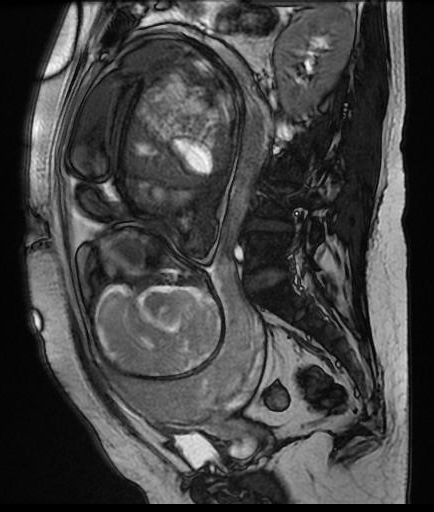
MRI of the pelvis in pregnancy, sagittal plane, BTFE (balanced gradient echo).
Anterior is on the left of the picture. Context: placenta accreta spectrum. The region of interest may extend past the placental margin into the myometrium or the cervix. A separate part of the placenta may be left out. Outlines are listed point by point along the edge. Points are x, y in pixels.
Position of the placenta accreta region of interest: outline 259,89 270,109 270,137 234,247 236,276 265,331 259,380 232,418 184,430 153,425 121,399 93,362 133,382 173,382 198,376 218,358 229,333 219,261 243,155 248,93.
At its thickest the region measures about 15% of its long extent. It spans about 65% of the picture's height.